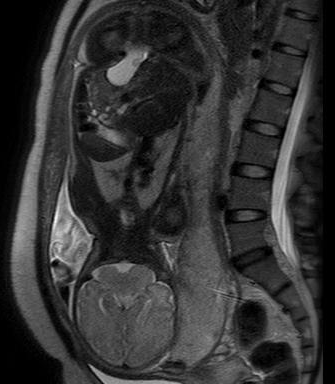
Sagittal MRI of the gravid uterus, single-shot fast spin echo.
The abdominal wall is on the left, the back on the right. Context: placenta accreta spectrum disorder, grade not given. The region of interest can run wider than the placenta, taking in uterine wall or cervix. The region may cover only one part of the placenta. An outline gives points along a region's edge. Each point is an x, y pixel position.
From top to bottom the region of interest for placenta accreta covers roughly 80% of the picture.
Region of interest for placenta accreta: outline 221,73 228,142 217,193 219,217 236,284 233,353 251,372 237,381 207,381 165,371 179,344 182,320 180,250 190,218 194,123.